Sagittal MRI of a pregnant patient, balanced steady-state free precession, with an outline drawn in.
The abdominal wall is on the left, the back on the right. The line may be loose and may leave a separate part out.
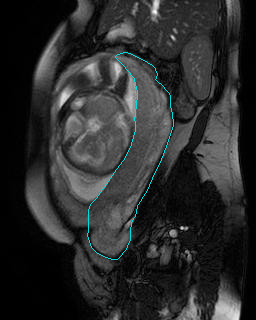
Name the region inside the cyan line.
The placenta accreta region of interest. At its thickest the region measures about 20% of its long extent.